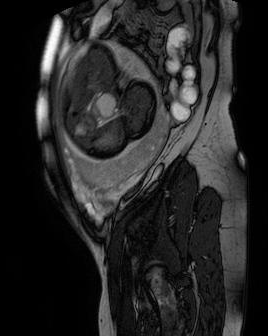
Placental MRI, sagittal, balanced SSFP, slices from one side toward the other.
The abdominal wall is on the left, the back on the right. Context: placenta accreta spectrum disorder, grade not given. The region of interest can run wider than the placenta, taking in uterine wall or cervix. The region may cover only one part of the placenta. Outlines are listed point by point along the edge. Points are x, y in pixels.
Image 1: placental region of interest, outline (161, 99) (167, 114) (167, 134) (156, 158) (134, 193) (123, 198) (99, 225) (74, 196) (62, 144) (88, 162) (125, 156) (152, 128).
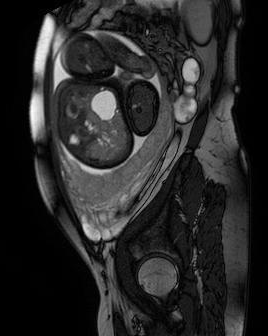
Image 2: region of interest, outline (163, 78) (172, 103) (172, 139) (132, 204) (130, 215) (120, 232) (104, 241) (90, 239) (80, 226) (65, 195) (59, 149) (65, 162) (75, 163) (82, 171) (97, 176) (115, 171) (131, 161) (159, 119).
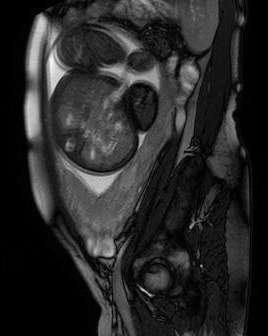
Image 3: region of interest, outline (161, 66) (171, 99) (173, 126) (151, 164) (124, 228) (116, 236) (114, 253) (96, 256) (87, 249) (62, 199) (55, 166) (56, 153) (60, 169) (76, 179) (91, 195) (106, 192) (138, 153) (154, 123) (163, 88).
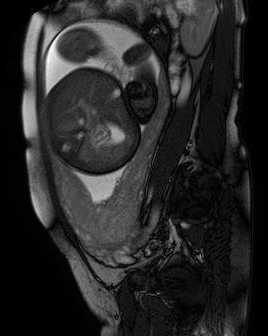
Image 4: region of interest, outline (163, 67) (170, 104) (151, 162) (139, 231) (128, 261) (112, 264) (92, 254) (74, 227) (54, 186) (48, 150) (86, 186) (92, 203) (103, 206) (141, 148) (159, 103).
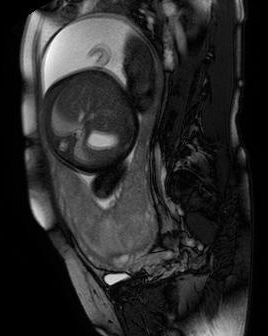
Image 5: region of interest, outline (156, 103) (148, 163) (159, 224) (151, 249) (119, 272) (101, 271) (86, 258) (57, 208) (42, 136) (54, 161) (79, 179) (99, 210) (110, 212) (120, 198) (146, 117).
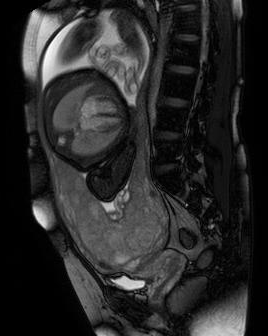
Image 6: region of interest, outline (146, 81) (150, 173) (168, 214) (162, 248) (177, 251) (186, 261) (183, 274) (168, 283) (121, 272) (98, 275) (81, 253) (56, 202) (49, 160) (49, 152) (74, 169) (111, 220) (120, 218) (131, 197) (140, 125) (138, 95).
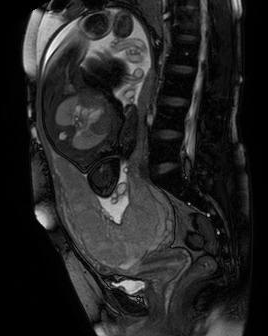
Image 7: region of interest, outline (152, 68) (153, 94) (145, 120) (146, 168) (173, 209) (170, 245) (185, 248) (191, 258) (182, 277) (160, 284) (134, 275) (106, 275) (88, 262) (58, 215) (49, 165) (55, 153) (66, 161) (88, 184) (103, 213) (119, 224) (130, 199) (128, 165) (138, 143) (141, 92).
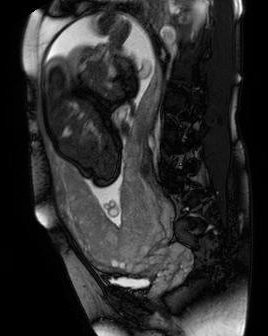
Image 8: region of interest, outline (158, 68) (158, 102) (144, 143) (158, 184) (174, 209) (170, 238) (142, 271) (106, 273) (90, 262) (67, 228) (56, 200) (42, 133) (118, 230) (122, 227) (126, 149) (137, 110).
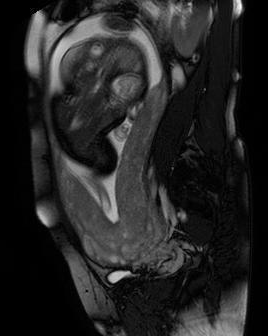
Image 9: region of interest, outline (163, 80) (162, 111) (149, 141) (143, 172) (165, 232) (141, 260) (129, 266) (102, 266) (89, 257) (61, 205) (57, 154) (104, 219) (115, 225) (119, 221) (116, 177) (121, 158) (140, 112).
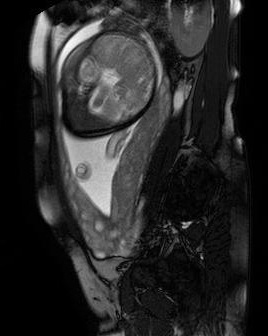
Image 10: region of interest, outline (167, 74) (171, 111) (145, 174) (136, 211) (139, 230) (125, 256) (116, 254) (97, 257) (83, 239) (67, 205) (62, 187) (64, 157) (69, 174) (93, 206) (105, 219) (110, 217) (116, 171).
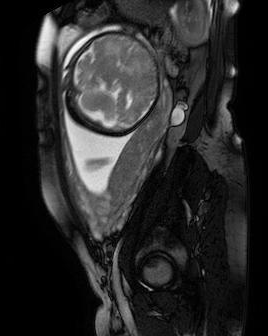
Image 11: region of interest, outline (166, 80) (172, 98) (166, 128) (131, 201) (119, 209) (107, 187) (112, 168) (125, 143) (157, 107).
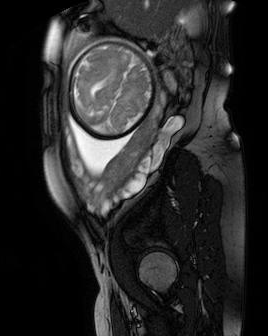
Image 12: region of interest, outline (160, 83) (166, 105) (150, 149) (130, 178) (114, 196) (106, 196) (102, 172) (128, 143) (148, 115) (158, 98).